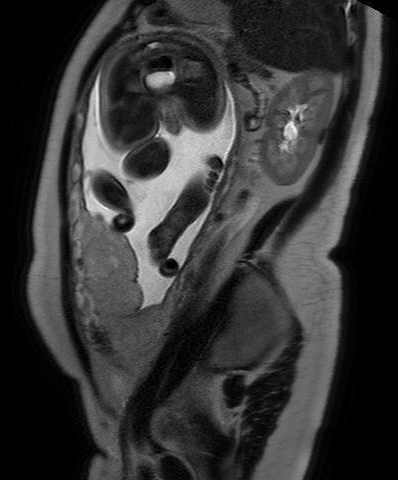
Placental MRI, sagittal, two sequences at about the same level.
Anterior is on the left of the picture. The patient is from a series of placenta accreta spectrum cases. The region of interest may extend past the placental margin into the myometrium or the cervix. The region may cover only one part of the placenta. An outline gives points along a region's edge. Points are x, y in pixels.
Image 1, single-shot turbo spin echo (ssh-TSE): region of interest for placenta accreta, outline 85,212 125,241 134,265 133,283 141,299 136,311 161,303 179,278 174,311 159,349 148,365 136,372 124,371 101,357 89,342 77,312 71,245 76,225.
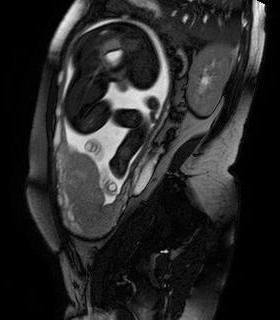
Image 2, balanced turbo field echo: region of interest, outline 68,148 87,156 94,164 99,175 101,204 114,203 122,187 129,181 118,222 95,238 80,236 65,224 62,217 57,187 58,163.